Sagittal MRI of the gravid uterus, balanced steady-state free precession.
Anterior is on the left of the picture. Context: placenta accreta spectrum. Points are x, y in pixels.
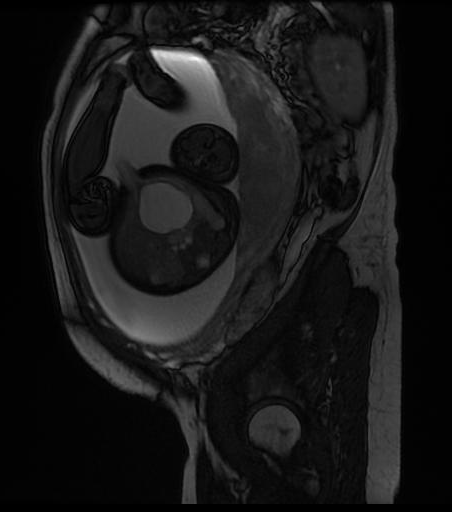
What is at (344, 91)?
Maternal kidney.
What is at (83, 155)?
Fetal limb.
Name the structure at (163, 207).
Fetal trunk.
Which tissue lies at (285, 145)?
Placenta.
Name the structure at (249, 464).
Hip or thigh muscle.